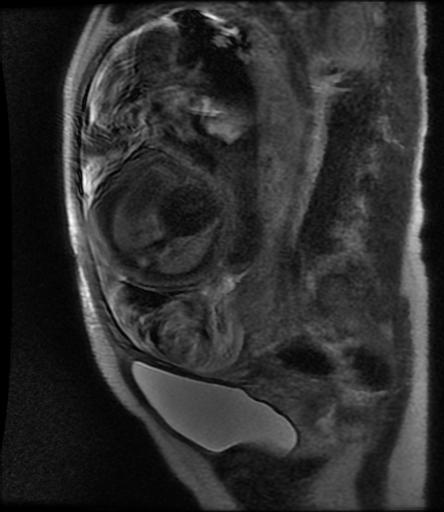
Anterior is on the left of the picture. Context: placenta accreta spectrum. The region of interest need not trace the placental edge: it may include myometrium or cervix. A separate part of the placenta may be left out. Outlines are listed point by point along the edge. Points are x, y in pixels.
MRI of the pelvis in pregnancy, sagittal plane, single-shot turbo spin echo (ssh-TSE).
Position of the placental region of interest: outline 256,26 267,26 296,49 313,87 314,103 307,163 284,253 283,334 273,351 276,361 296,377 286,395 267,402 219,378 235,370 245,352 243,282 258,262 265,233 251,44 251,27.
The region fills about 7% of the picture.